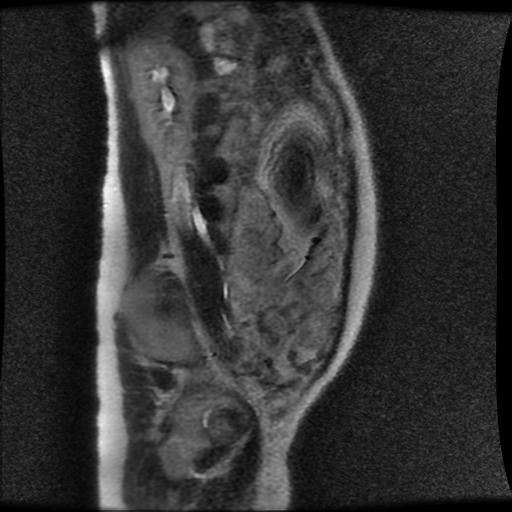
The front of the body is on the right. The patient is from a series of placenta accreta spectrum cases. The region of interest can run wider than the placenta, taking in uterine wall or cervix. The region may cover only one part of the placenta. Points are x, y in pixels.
MRI of the pelvis in pregnancy, sagittal plane, single-shot turbo spin echo.
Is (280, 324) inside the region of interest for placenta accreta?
Yes, it is inside.
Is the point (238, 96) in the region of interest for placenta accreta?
No.
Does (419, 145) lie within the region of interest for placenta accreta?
No, it lies outside the region.